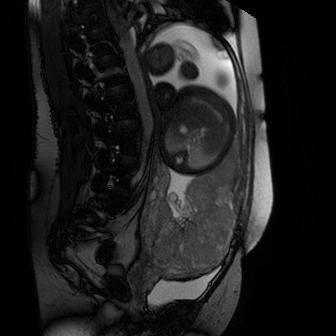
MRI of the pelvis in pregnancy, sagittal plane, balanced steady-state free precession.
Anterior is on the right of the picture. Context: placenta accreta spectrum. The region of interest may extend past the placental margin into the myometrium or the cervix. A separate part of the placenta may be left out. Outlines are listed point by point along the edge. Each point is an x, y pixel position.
- The region of interest for placenta accreta takes up about 9% of the picture's area.
Region of interest for placenta accreta: outline 243,120 227,158 190,184 188,198 194,210 183,220 172,215 165,197 168,172 154,153 137,221 134,261 128,271 137,290 149,291 161,278 194,278 226,258 244,197 247,148.